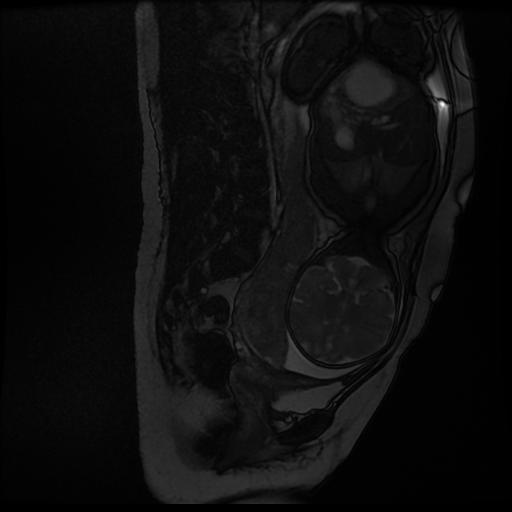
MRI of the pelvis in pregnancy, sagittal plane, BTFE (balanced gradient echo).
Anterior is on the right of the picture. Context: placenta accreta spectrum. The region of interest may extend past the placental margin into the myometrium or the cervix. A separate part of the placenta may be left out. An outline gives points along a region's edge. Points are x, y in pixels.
- The placental region of interest is at most about 20% as thick as it is long.
- From top to bottom the region covers roughly 55% of the picture.
Placental region of interest: outline 299,126 277,150 284,204 281,218 268,252 244,280 233,304 230,330 238,359 231,366 229,385 239,392 274,397 286,388 281,368 286,345 283,302 290,278 312,244 314,215 302,188 299,163 303,129.